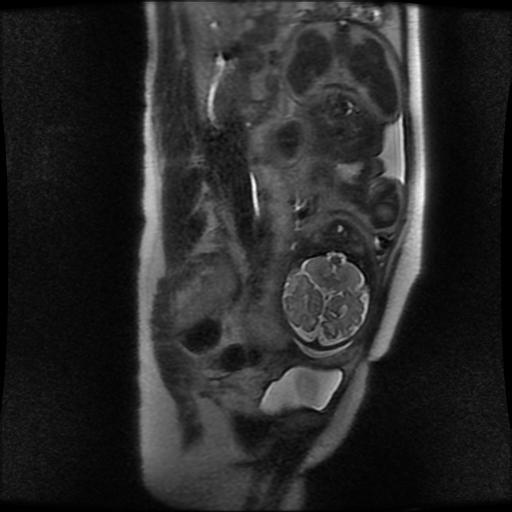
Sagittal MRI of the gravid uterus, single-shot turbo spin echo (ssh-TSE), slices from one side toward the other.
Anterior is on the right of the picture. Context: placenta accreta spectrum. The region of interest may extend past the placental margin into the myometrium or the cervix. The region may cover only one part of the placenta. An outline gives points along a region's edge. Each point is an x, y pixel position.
Image 1: placenta accreta region of interest, outline 270,167 258,167 262,209 249,327 251,341 262,349 289,350 274,308 293,211 286,181.
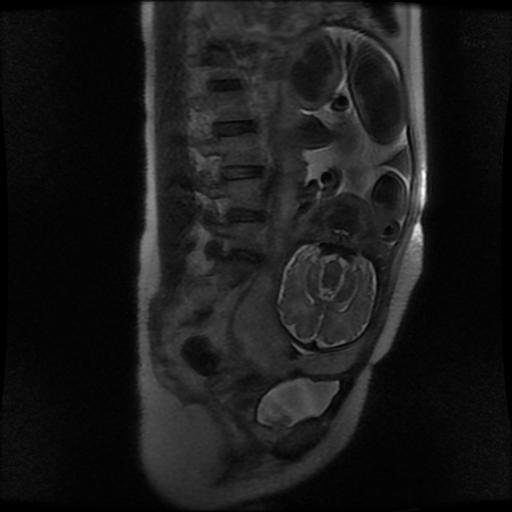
Image 2: region of interest, outline 284,89 273,123 278,184 271,204 274,237 270,255 254,276 231,325 241,365 218,372 210,384 222,407 232,410 249,409 262,391 291,376 348,373 363,353 366,335 350,351 319,356 297,352 277,328 271,296 304,163 283,136 297,109.
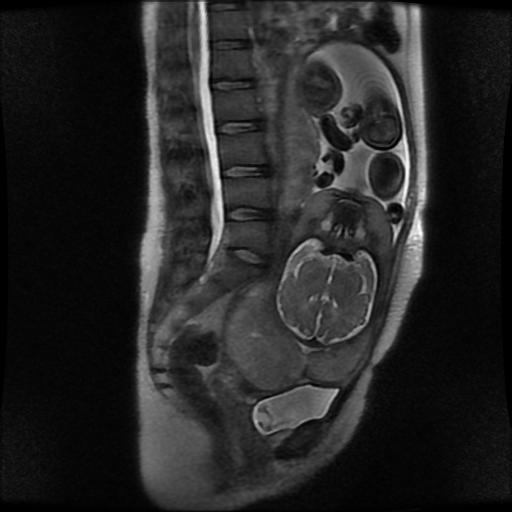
Image 3: region of interest, outline 284,67 275,243 266,273 232,301 221,332 227,364 210,374 213,394 228,402 282,390 302,377 347,378 376,332 377,324 354,343 308,356 285,338 268,310 269,279 282,240 309,187 318,149 312,122 294,98 291,72.
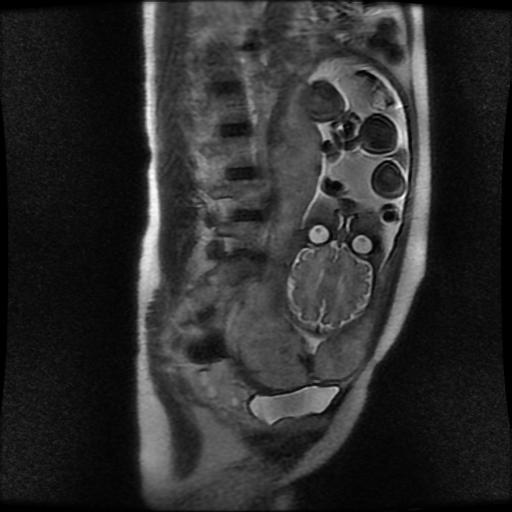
Image 4: region of interest, outline 290,75 268,123 276,200 274,217 249,277 229,314 227,355 203,369 204,379 213,393 249,396 279,391 313,378 324,381 338,378 361,358 388,284 390,254 374,309 356,328 336,341 327,342 316,356 304,351 282,320 283,259 313,193 318,149 314,128 299,109 297,90.
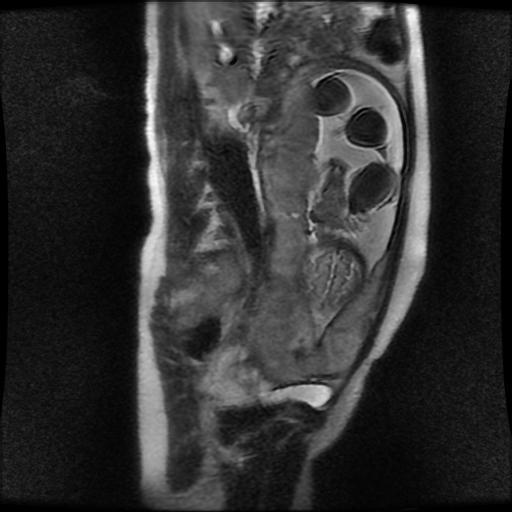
Image 5: region of interest, outline 297,69 275,102 260,142 259,177 268,206 269,239 246,347 265,380 273,385 349,368 374,337 390,270 390,253 373,270 361,297 330,324 318,346 304,298 294,283 306,240 302,199 314,178 311,154 316,140 315,118 305,106 307,83.
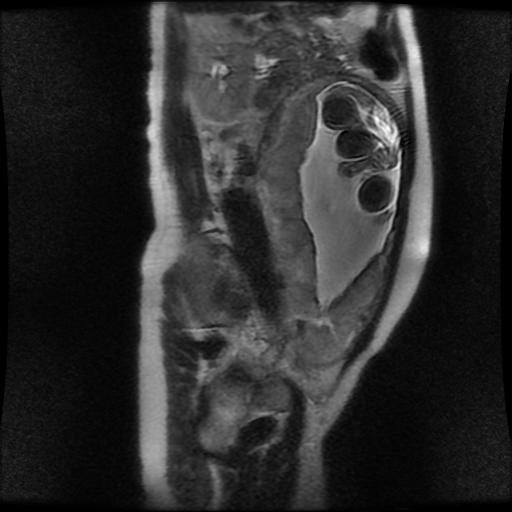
Image 6: region of interest, outline 304,83 279,103 257,170 278,265 284,345 302,363 324,364 347,353 376,319 392,287 392,260 382,257 339,301 315,307 311,243 300,223 294,169 314,130 313,93.
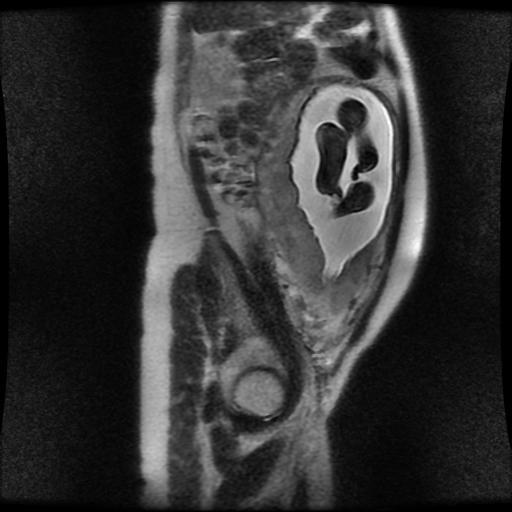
Image 7: region of interest, outline 313,85 299,87 269,113 259,154 258,195 279,283 300,340 319,350 341,342 361,315 384,274 388,238 383,230 345,264 341,276 329,287 322,282 322,252 298,206 297,189 284,160 291,149 299,110.